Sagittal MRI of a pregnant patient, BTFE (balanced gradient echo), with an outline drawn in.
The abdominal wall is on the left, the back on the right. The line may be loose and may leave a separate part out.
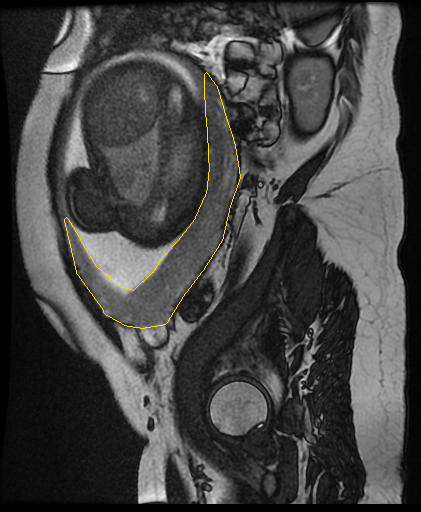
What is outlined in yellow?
The placenta accreta region of interest. It fills about 4% of the picture.